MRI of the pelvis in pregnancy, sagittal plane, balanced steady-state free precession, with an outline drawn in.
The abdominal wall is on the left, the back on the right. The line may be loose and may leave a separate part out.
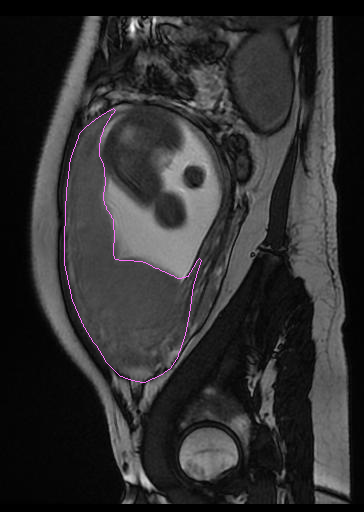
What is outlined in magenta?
The placenta accreta region of interest. It spans about 55% of the picture's height. It fills about 8% of the picture.